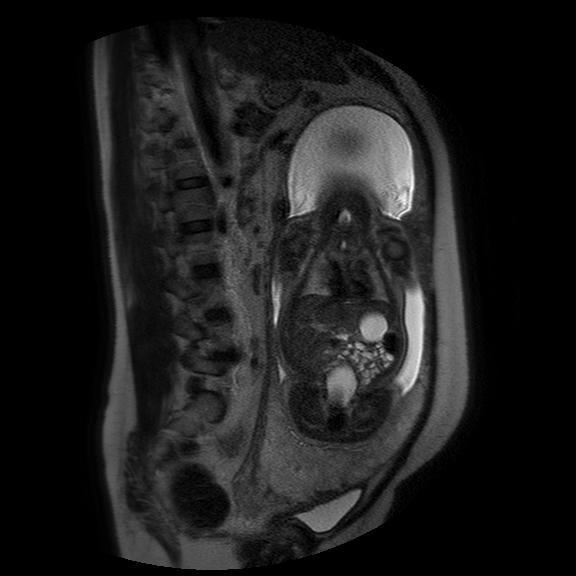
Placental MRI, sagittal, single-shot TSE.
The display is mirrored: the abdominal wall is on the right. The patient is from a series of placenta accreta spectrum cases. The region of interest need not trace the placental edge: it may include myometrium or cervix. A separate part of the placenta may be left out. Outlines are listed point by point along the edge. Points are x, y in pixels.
Placenta accreta region of interest: outline 270,373 266,413 242,480 245,507 296,502 365,478 403,444 424,400 420,381 376,440 347,456 340,450 310,446 290,430.
- The region takes up about 3% of the picture's area.
- It spans about 25% of the picture's height.